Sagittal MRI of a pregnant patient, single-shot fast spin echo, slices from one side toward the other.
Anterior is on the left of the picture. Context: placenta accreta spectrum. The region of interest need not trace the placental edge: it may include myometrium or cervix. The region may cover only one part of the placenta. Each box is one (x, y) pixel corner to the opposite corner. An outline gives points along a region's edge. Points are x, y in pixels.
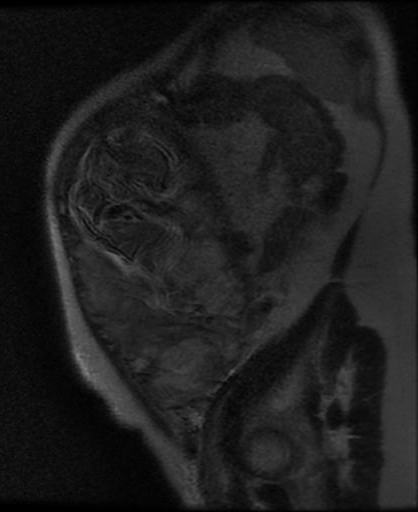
Image 1: placental region of interest, outline 205,186 237,254 253,302 254,331 238,367 181,405 159,400 101,342 72,272 72,251 99,253 153,306 183,313 174,265 191,234 182,213 188,193.
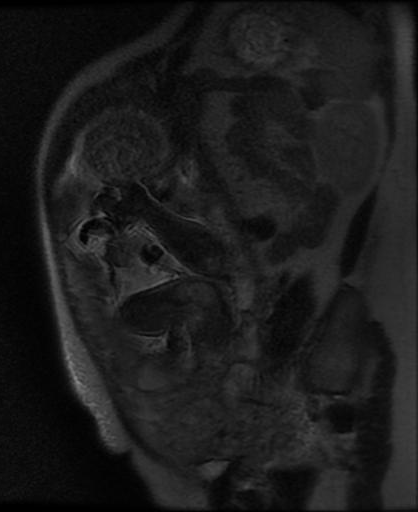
Image 2: region of interest, outline 213,189 237,213 268,287 258,422 230,450 182,459 159,448 119,397 96,354 67,262 88,261 101,313 122,337 173,366 217,371 228,364 238,308 235,271 210,223.
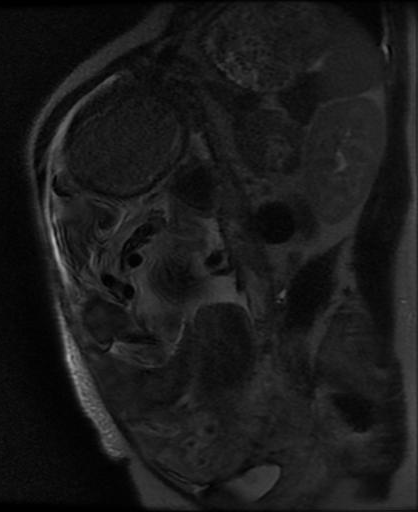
Image 3: region of interest, outline 242,186 264,247 275,357 274,413 251,463 202,484 170,472 136,445 118,419 216,415 238,403 248,390 254,344 252,292 223,230 222,214 223,199.
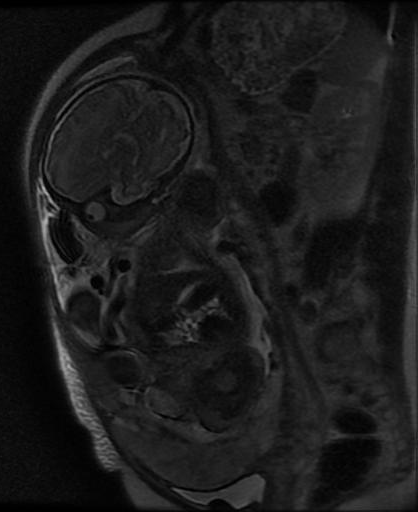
Image 4: region of interest, outline 66,319 83,346 105,364 124,401 179,438 211,443 240,435 254,416 273,372 292,368 321,422 311,457 296,471 243,474 203,491 185,492 162,481 117,434 95,394.
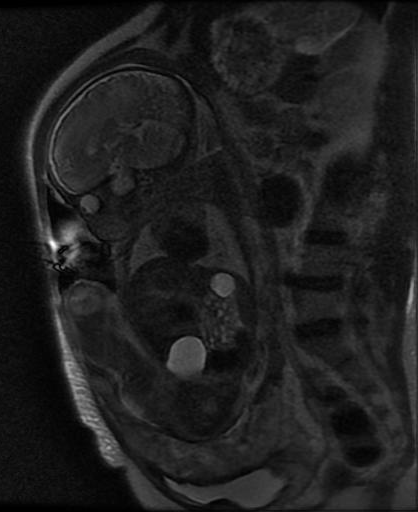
Image 5: region of interest, outline 275,327 326,439 308,467 266,467 222,484 178,484 122,440 92,398 84,357 104,375 127,420 183,440 231,437 245,424 270,367.
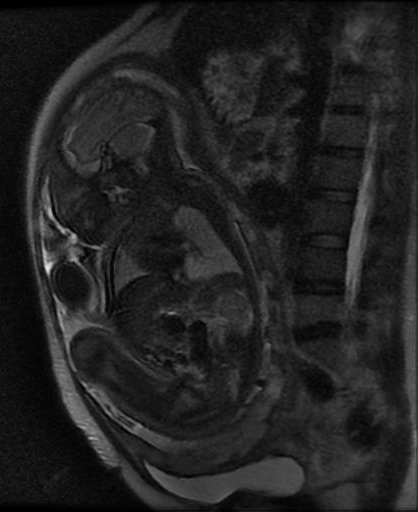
Image 6: region of interest, outline 277,358 293,375 291,395 282,419 275,432 257,450 229,466 203,473 175,475 147,462 111,426 164,450 204,447 252,407 267,385.
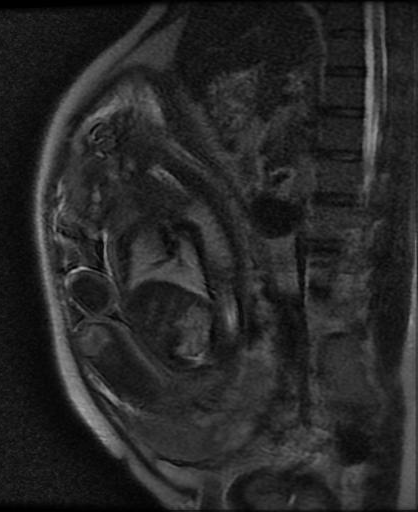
Image 7: region of interest, outline 252,361 277,361 274,370 279,394 257,438 222,460 182,462 153,444 109,406 104,396 147,421 177,429 206,427 228,406.
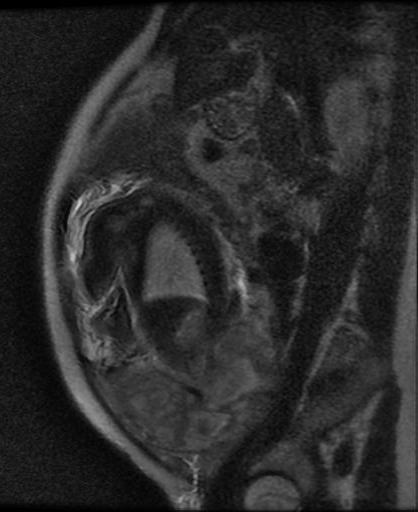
Image 8: region of interest, outline 266,300 279,377 240,433 212,453 188,458 154,448 119,422 91,363 123,373 151,362 171,377 191,379 209,364 220,337.
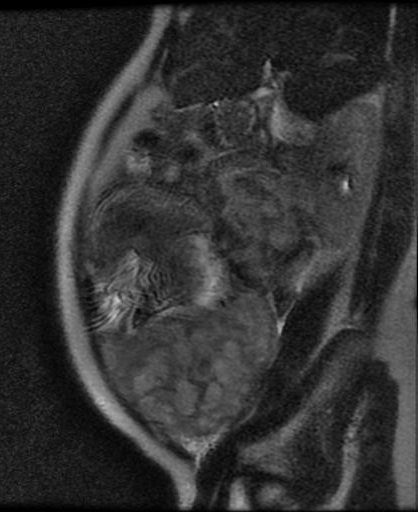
Image 9: region of interest, box (100, 291) to (280, 436).
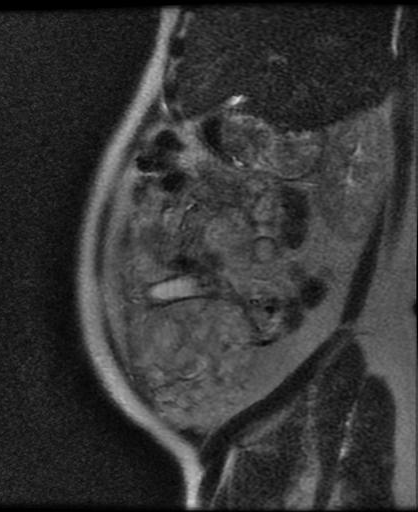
Image 10: region of interest, box (129, 297) to (253, 417).